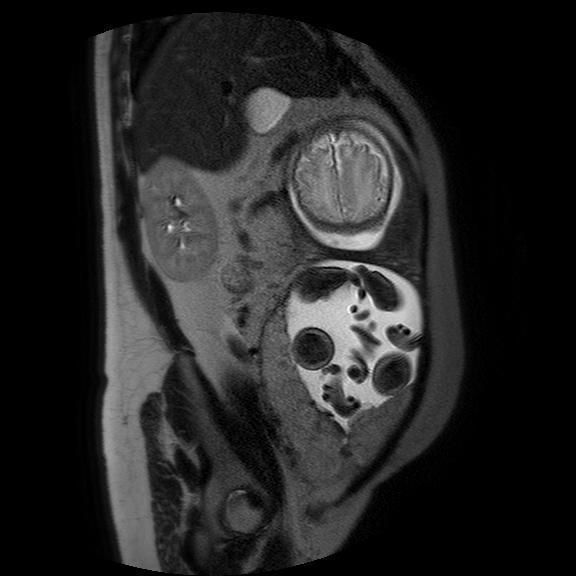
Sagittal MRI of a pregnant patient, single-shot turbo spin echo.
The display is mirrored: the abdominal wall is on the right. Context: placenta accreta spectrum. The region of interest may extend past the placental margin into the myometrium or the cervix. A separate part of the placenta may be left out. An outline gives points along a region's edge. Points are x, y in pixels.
The region of interest for placenta accreta takes up about 3% of the picture's area. From top to bottom the region covers roughly 30% of the picture.
Region of interest for placenta accreta: outline 277,304 262,335 268,405 299,477 321,488 380,452 408,402 412,384 378,408 361,410 343,445 334,425 319,416 301,385.